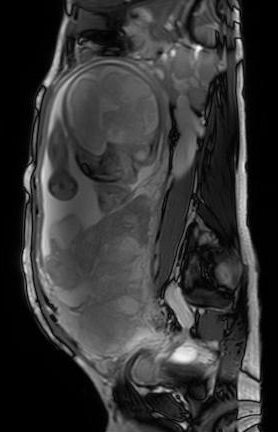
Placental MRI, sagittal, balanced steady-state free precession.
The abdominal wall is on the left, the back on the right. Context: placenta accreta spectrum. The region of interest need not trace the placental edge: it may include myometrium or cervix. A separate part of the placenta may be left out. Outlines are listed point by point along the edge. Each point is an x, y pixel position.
Position of the placenta accreta region of interest: outline 152,177 164,179 153,256 164,342 160,348 123,353 107,373 99,373 51,318 36,256 50,251 54,224 73,215 85,230.
- The region takes up about 14% of the picture's area.